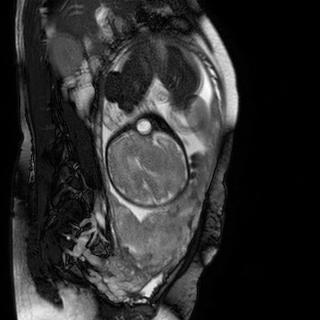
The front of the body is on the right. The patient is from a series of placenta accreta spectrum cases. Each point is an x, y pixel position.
Placental MRI, sagittal, balanced steady-state free precession.
Position of the fetal trunk: (151, 63) and (185, 73).
Position of the fetal brain: (132, 147) and (165, 162).
Position of the placenta: (160, 220) and (129, 229).